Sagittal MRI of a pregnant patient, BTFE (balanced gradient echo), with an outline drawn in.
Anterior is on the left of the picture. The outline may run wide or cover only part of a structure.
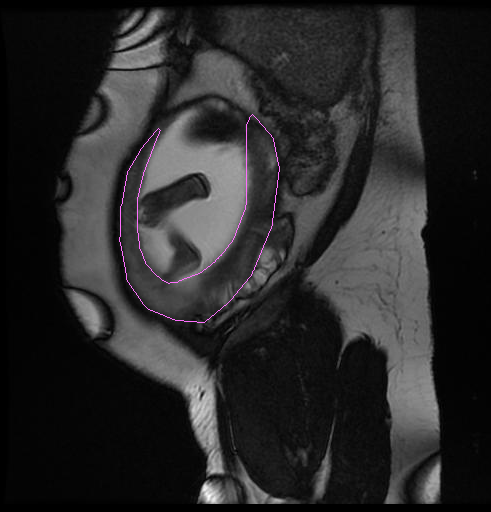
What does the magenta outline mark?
The region of interest for placenta accreta. It fills about 4% of the picture. From top to bottom the region covers roughly 40% of the picture.